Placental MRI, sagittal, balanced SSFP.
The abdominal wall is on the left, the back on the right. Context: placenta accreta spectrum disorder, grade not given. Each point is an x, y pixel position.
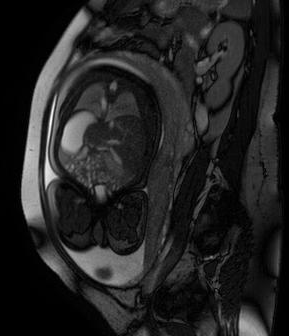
Position of the fetal trunk: (150, 122), (100, 130), (71, 141) and (132, 151).
Position of the placenta: (163, 182).
Position of the iliopsoas muscle: (193, 184) and (179, 226).
Position of the amniotic fluid: (91, 261).